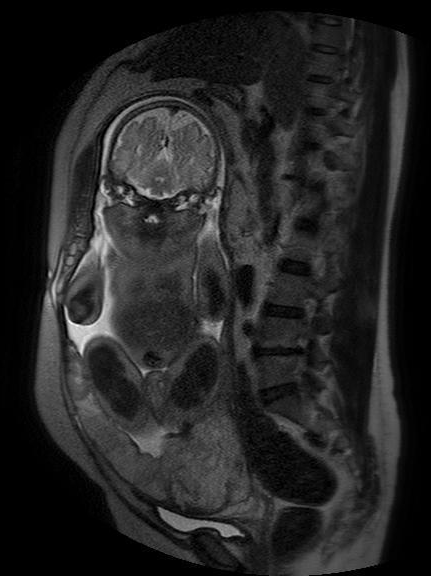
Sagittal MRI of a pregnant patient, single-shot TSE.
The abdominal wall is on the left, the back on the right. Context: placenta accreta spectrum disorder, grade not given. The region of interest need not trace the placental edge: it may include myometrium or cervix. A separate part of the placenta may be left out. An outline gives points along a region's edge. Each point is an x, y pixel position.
Measurements: The region of interest for placenta accreta spans about 30% of the picture's height. It takes up about 5% of the picture's area.
Region of interest for placenta accreta: outline 65,339 75,346 97,406 140,455 158,458 166,440 186,436 214,418 228,392 230,375 246,470 262,497 261,511 219,517 172,510 124,478 82,429 68,392.